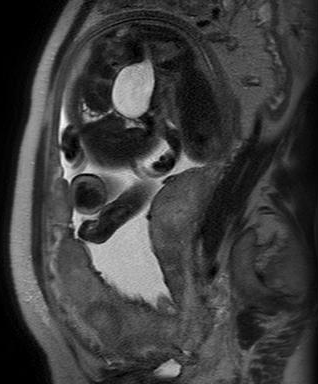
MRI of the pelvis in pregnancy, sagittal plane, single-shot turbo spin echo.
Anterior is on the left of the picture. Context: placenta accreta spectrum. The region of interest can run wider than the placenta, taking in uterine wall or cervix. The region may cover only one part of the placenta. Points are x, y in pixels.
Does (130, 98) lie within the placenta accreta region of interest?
No, it is outside.
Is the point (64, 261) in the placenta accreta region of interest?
Yes, it lies within the region.
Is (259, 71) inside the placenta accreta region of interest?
No, it lies outside the region.